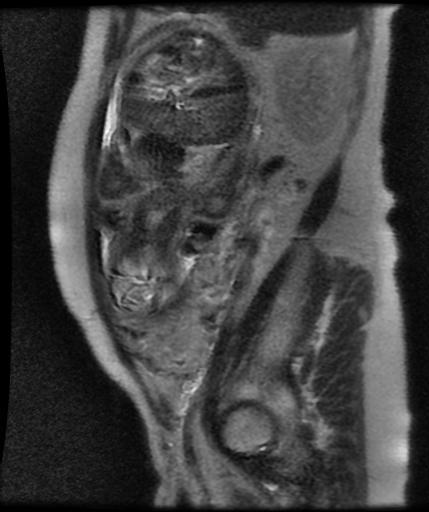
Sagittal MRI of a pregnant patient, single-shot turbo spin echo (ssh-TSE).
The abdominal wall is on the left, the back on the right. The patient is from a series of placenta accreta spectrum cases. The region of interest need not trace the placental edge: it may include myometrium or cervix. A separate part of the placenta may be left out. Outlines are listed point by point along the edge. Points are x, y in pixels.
The placenta accreta region of interest takes up about 4% of the picture's area. From top to bottom the region covers roughly 35% of the picture.
{"placenta accreta region of interest": "outline 247,201 224,313 197,372 179,379 147,365 127,350 120,327 181,296 202,255"}